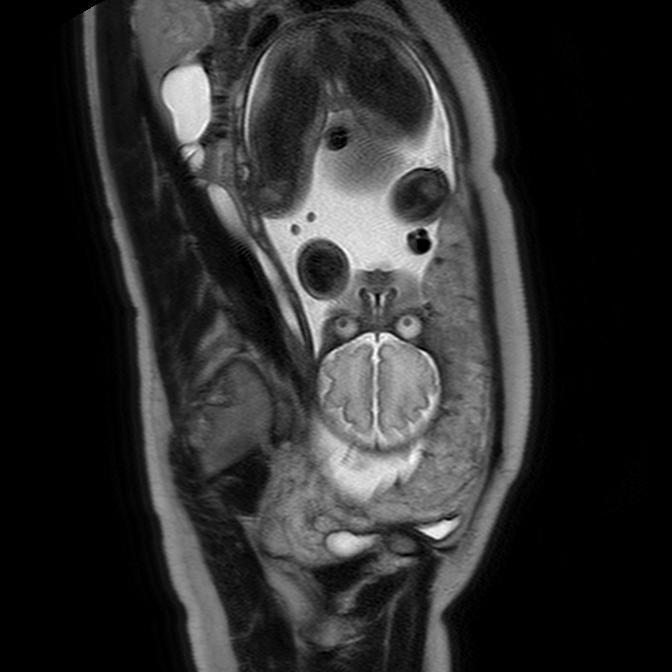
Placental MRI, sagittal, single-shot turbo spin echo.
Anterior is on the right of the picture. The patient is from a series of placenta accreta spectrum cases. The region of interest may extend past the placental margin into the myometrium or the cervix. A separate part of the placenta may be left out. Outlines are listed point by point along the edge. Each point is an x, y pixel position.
The placental region of interest takes up about 4% of the picture's area. At its thickest the region measures about 15% of its long extent.
Placental region of interest: outline (462, 190) (428, 279) (447, 385) (435, 424) (414, 470) (386, 493) (319, 521) (328, 533) (362, 536) (442, 523) (484, 470) (490, 363) (472, 210).